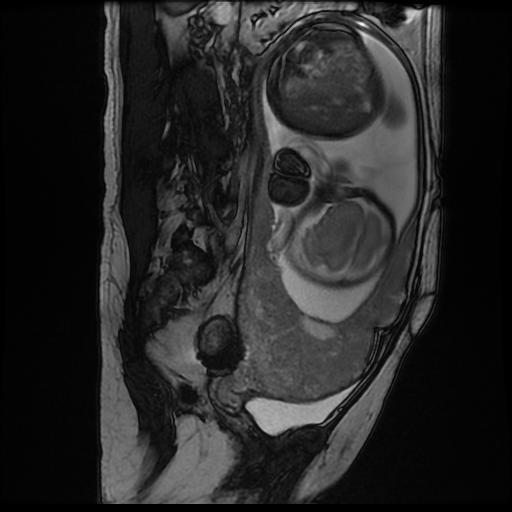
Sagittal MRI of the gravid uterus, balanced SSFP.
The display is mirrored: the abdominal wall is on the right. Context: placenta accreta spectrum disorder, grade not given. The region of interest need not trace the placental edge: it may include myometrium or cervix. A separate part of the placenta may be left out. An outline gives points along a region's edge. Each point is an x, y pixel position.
The placental region of interest fills about 7% of the picture.
{"placental region of interest": "outline 265,170 254,200 248,260 237,304 239,330 246,342 236,369 213,378 212,400 231,413 246,399 259,395 289,404 311,402 364,375 372,358 376,329 387,326 400,312 416,243 418,205 362,307 333,322 305,317 292,300 278,264 267,256 265,238 271,213"}